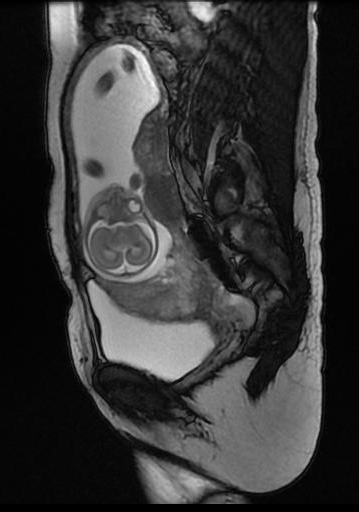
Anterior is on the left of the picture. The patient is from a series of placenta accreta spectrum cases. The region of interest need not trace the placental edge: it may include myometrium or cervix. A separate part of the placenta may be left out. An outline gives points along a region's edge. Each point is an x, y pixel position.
MRI of the pelvis in pregnancy, sagittal plane, balanced steady-state free precession, slices from one side toward the other.
Image 1: region of interest for placenta accreta, outline (173, 227) (183, 227) (192, 242) (207, 286) (208, 308) (191, 320) (166, 322) (114, 306) (97, 283) (101, 279) (151, 279) (174, 248).
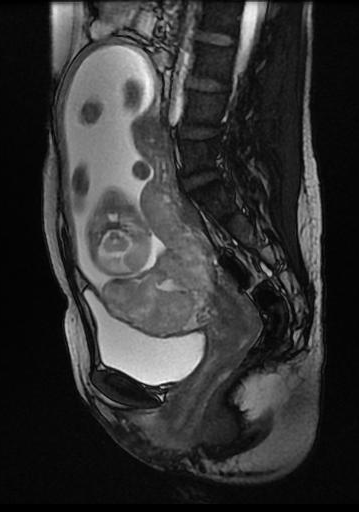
Image 2: region of interest, outline (152, 181) (168, 186) (198, 214) (245, 305) (255, 308) (262, 323) (250, 341) (230, 349) (201, 328) (151, 335) (104, 310) (98, 298) (104, 284) (141, 275) (165, 249) (139, 206) (142, 188).
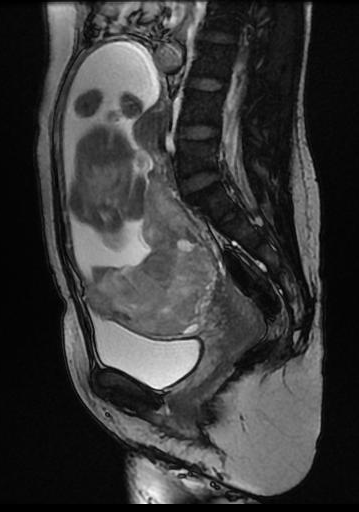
Image 3: region of interest, outline (163, 156) (176, 198) (207, 223) (226, 276) (256, 310) (257, 334) (238, 351) (142, 336) (96, 316) (85, 296) (84, 283) (147, 257) (147, 191).
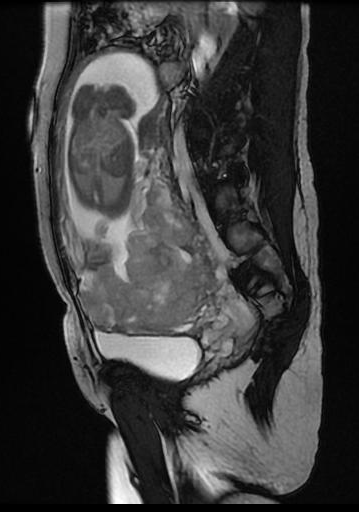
Image 4: region of interest, outline (161, 145) (200, 235) (260, 317) (254, 343) (236, 358) (203, 354) (182, 336) (99, 329) (79, 300) (65, 229) (107, 245) (113, 270) (127, 281) (130, 238) (141, 228) (129, 210) (135, 160) (143, 149).
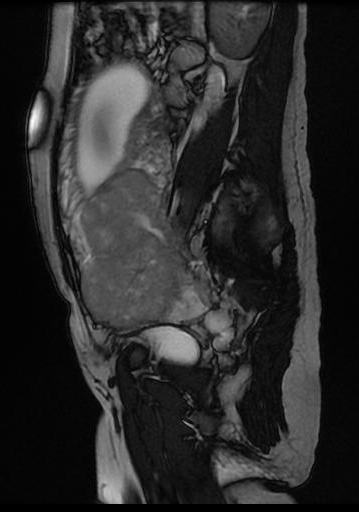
Image 5: region of interest, outline (124, 166) (152, 181) (206, 273) (206, 302) (198, 315) (168, 326) (120, 333) (100, 327) (86, 312) (65, 201).
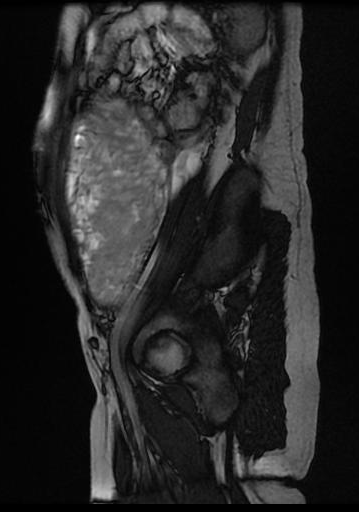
Image 6: region of interest, outline (121, 103) (140, 115) (170, 180) (167, 207) (148, 259) (124, 297) (115, 301) (99, 297) (90, 288) (69, 172) (72, 147) (86, 116) (92, 109).
The region is largest on image 4.